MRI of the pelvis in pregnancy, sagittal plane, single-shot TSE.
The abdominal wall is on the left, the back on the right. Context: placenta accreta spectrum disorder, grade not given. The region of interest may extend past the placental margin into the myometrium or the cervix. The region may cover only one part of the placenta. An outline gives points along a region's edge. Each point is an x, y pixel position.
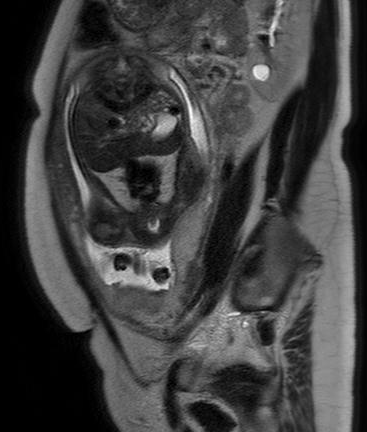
- From top to bottom the region of interest for placenta accreta covers roughly 30% of the picture.
Region of interest for placenta accreta: outline 210,191 213,200 207,214 195,287 170,329 150,330 111,310 89,267 112,286 148,295 168,292 175,277 171,251 175,222.